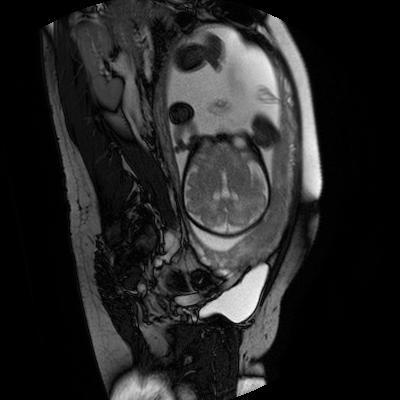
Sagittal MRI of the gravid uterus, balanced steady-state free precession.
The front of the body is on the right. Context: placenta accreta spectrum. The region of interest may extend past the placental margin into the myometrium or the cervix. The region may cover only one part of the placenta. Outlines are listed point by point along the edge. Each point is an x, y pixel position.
{"region of interest for placenta accreta": "outline 284,70 281,71 283,132 274,157 273,196 262,224 227,252 208,250 187,225 196,253 217,278 238,275 264,258 281,240 291,201 297,146 292,83"}
The region is at most about 15% as thick as it is long.